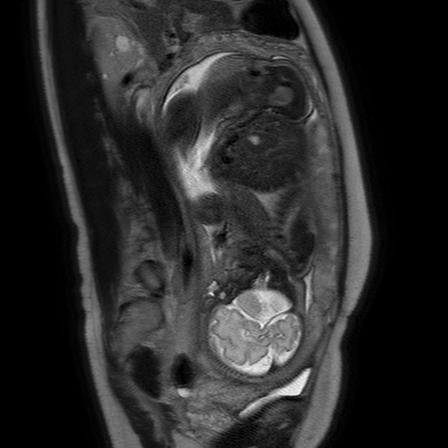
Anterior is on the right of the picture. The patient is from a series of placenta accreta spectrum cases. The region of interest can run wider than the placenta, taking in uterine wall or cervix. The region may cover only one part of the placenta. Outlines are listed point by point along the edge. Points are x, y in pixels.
Sagittal MRI of a pregnant patient, single-shot turbo spin echo (ssh-TSE).
The region of interest for placenta accreta spans about 65% of the picture's height.
Position of the region of interest for placenta accreta: outline 327,116 319,117 312,136 312,176 325,230 316,297 309,312 311,325 304,350 286,371 268,381 231,382 221,373 206,369 191,399 196,412 236,411 243,403 287,383 312,358 319,343 339,281 341,204 334,164 334,133.